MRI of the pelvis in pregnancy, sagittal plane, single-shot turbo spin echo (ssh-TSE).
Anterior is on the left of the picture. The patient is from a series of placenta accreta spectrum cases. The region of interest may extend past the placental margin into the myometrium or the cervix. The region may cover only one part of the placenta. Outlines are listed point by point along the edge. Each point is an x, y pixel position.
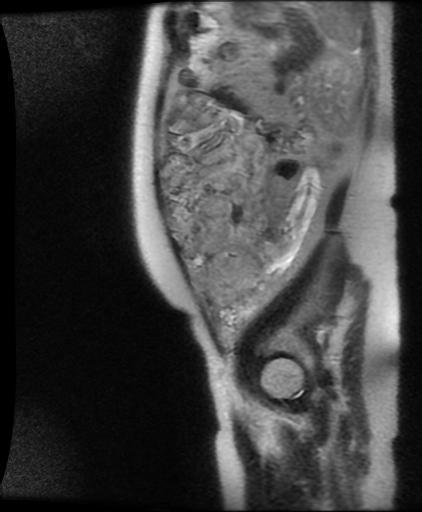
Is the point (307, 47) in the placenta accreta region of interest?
No, it is outside.
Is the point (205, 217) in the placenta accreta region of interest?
Yes, it is inside.
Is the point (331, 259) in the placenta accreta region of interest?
No.
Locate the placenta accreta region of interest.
Placenta accreta region of interest: outline 198,93 248,117 268,185 255,281 227,314 215,314 198,290 159,195 171,97.